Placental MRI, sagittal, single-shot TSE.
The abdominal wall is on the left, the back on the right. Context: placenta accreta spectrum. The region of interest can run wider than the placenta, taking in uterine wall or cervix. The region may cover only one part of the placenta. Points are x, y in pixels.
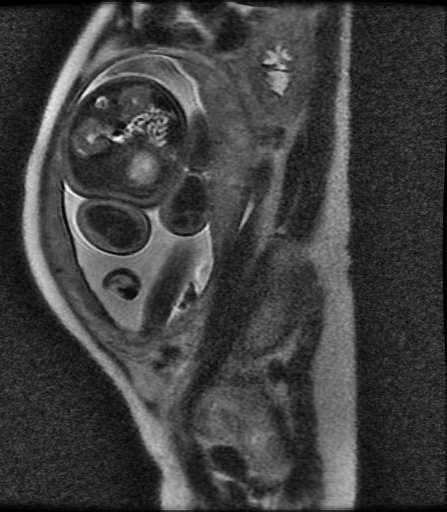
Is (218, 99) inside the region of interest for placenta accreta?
Yes.
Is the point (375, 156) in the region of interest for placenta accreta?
No, it is outside.
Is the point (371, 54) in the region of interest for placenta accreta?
No, it lies outside the region.